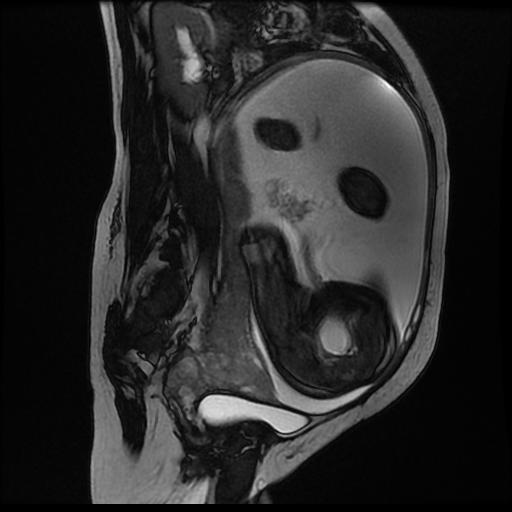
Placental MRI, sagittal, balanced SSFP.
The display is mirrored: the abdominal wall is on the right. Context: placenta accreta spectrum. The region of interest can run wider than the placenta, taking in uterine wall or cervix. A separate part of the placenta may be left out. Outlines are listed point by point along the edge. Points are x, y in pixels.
Region of interest for placenta accreta: outline 227,105 214,121 211,141 223,213 223,264 205,317 205,348 193,353 183,349 166,374 167,393 181,400 233,392 279,401 247,328 249,293 236,239 248,209.
The region is at most about 20% as thick as it is long.